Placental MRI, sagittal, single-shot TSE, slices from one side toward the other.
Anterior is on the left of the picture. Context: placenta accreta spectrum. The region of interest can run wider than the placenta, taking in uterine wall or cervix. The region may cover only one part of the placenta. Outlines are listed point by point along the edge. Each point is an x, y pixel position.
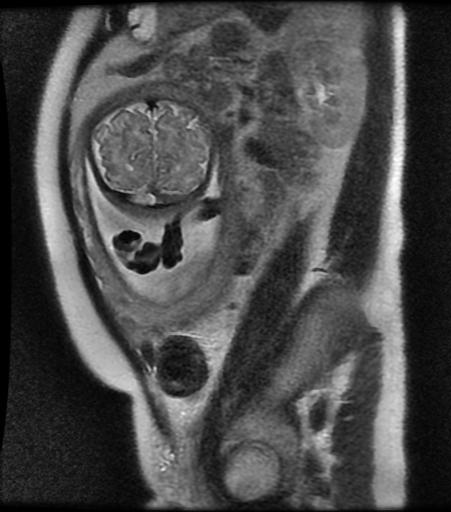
Image 1: placental region of interest, outline 82,155 101,248 116,276 141,303 165,306 203,284 224,233 228,198 236,188 241,228 233,274 219,296 179,326 136,340 113,312 88,262 71,185 71,174.
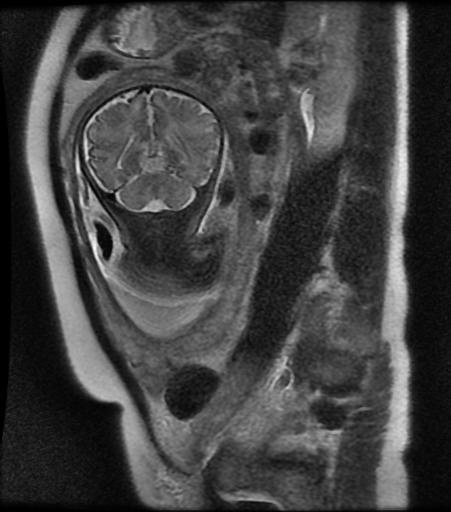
Image 2: region of interest, outline 245,199 254,226 240,299 223,339 195,349 176,351 176,369 158,391 146,386 121,350 101,309 72,225 76,214 81,218 94,264 123,311 141,334 156,341 170,340 198,327 222,299 235,270.
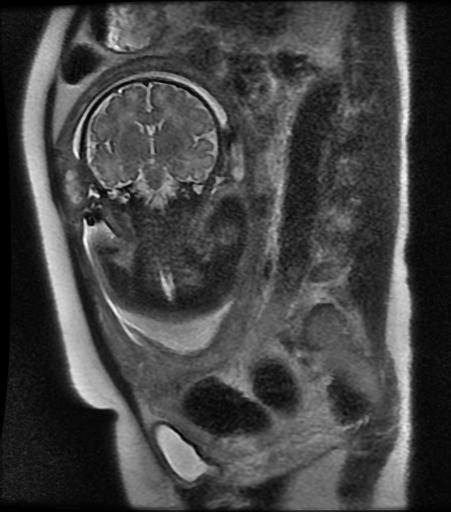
Image 3: region of interest, outline 56,146 61,146 77,161 86,179 82,247 114,320 131,344 143,347 130,330 143,334 154,345 170,353 200,351 230,320 242,298 245,284 250,301 229,361 185,388 161,392 134,388 117,367 98,328 68,237 58,197.
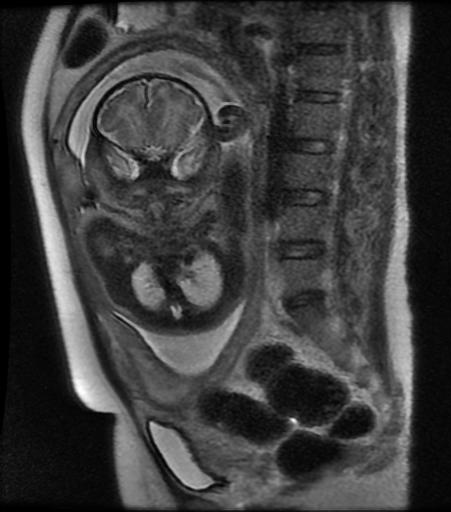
Image 4: region of interest, outline 54,138 61,141 79,164 82,200 76,215 76,230 90,285 112,315 137,331 139,341 161,367 186,377 210,376 191,405 176,408 153,404 113,354 91,310 74,261 50,168.
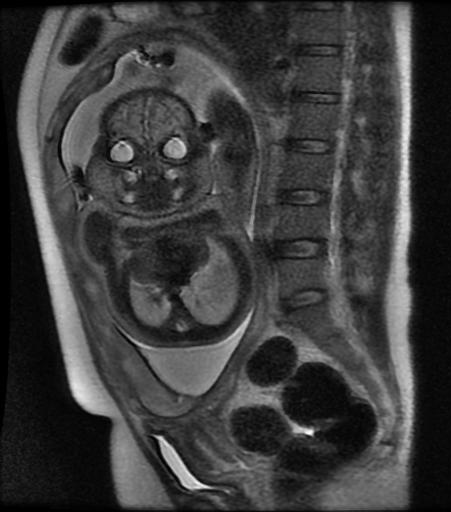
Image 5: region of interest, outline 102,50 113,56 111,76 75,104 61,132 60,157 73,209 73,251 81,267 96,283 114,331 130,344 167,388 208,406 229,444 245,459 248,468 208,483 183,462 166,438 145,427 106,365 50,204 45,137 63,94 77,74.
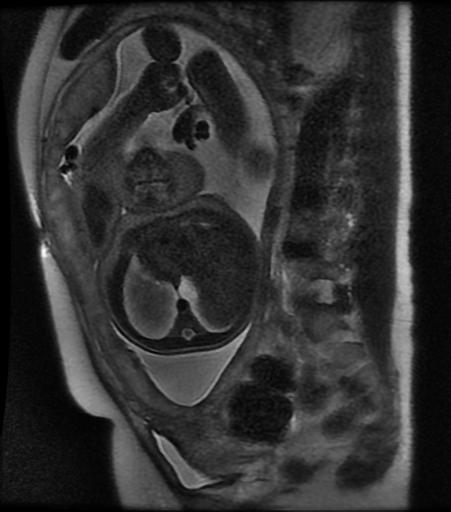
Image 6: region of interest, outline 112,42 113,86 66,146 58,169 73,204 75,226 106,318 151,381 178,407 195,406 226,386 218,404 223,429 221,449 216,456 202,463 188,458 173,442 152,428 104,367 79,295 41,206 39,159 49,110 67,78 91,49 96,44.
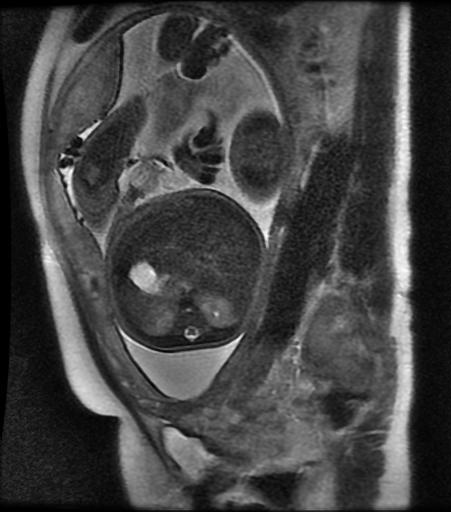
Image 7: region of interest, outline 120,24 120,84 97,115 63,145 59,164 59,179 71,210 93,239 99,256 103,297 110,321 140,371 162,392 177,400 198,399 211,387 240,345 244,344 246,349 227,380 217,405 170,420 135,402 112,373 86,314 51,213 46,176 53,114 63,87 81,59.
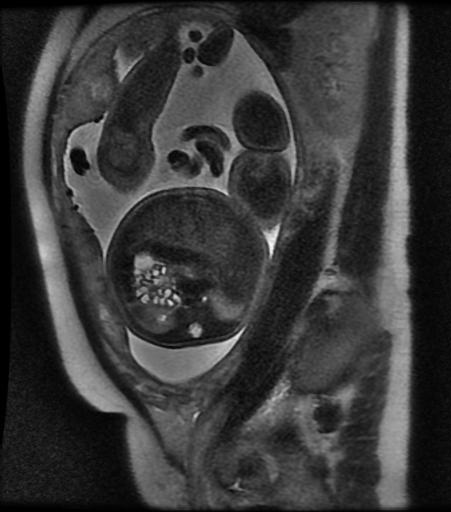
Image 8: region of interest, outline 105,32 111,33 114,50 114,89 98,116 74,126 68,133 62,157 62,178 70,204 86,221 95,242 99,283 115,312 131,362 141,368 144,376 123,362 80,292 55,211 48,170 52,121 65,82.
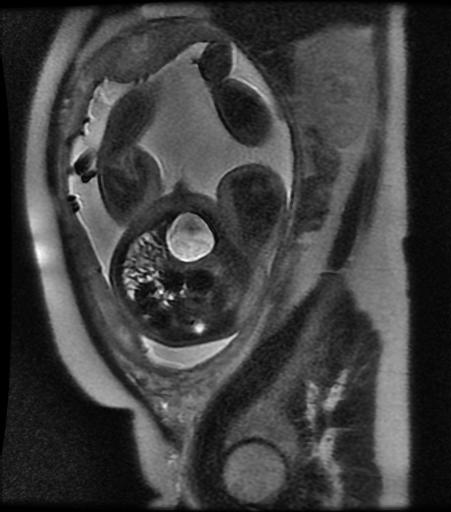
Image 9: region of interest, outline 171,20 202,20 226,31 227,39 199,39 137,77 98,82 62,151 68,205 141,357 122,351 101,328 71,261 59,194 55,126 63,91 92,55 122,32.
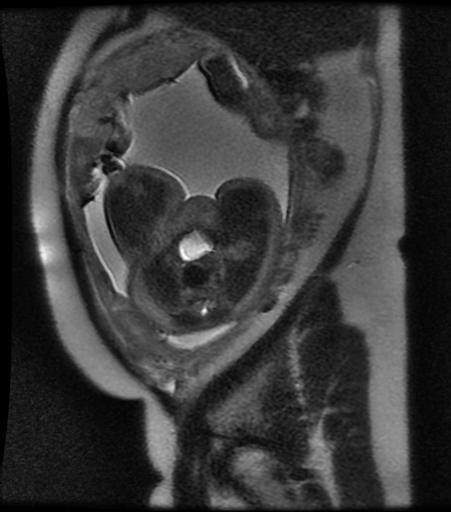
Image 10: region of interest, outline 183,28 199,31 217,47 203,52 166,81 115,98 108,131 84,173 80,191 88,240 112,294 128,302 130,312 155,337 178,350 171,357 143,359 122,346 90,300 68,220 63,129 74,85 105,57 163,30.
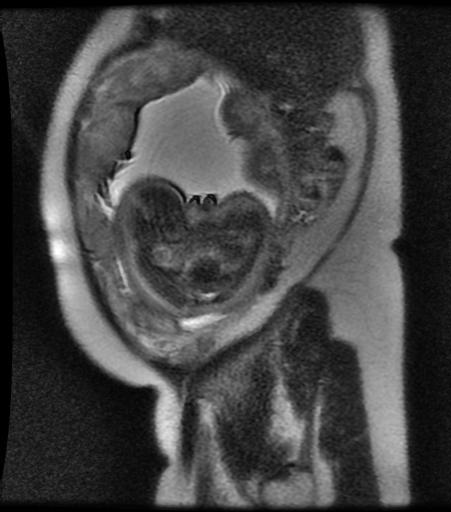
Image 11: region of interest, outline 131,41 168,42 207,62 181,89 136,110 130,150 100,198 99,223 124,295 165,315 175,326 168,332 131,322 108,302 82,247 72,181 84,100 103,62.